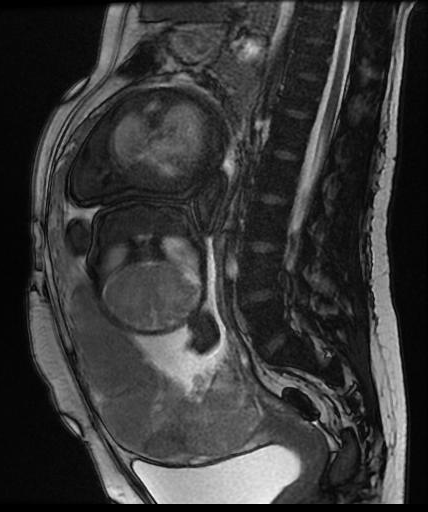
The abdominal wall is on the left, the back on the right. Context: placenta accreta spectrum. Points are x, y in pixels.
Sagittal MRI of a pregnant patient, BTFE (balanced gradient echo).
Position of the maternal vertebral body: (277, 176), (265, 223) and (267, 319).
Position of the fetal face or neck: (169, 204).
Position of the amniotic fluid: (184, 366).
Position of the maternal bladder: (273, 471).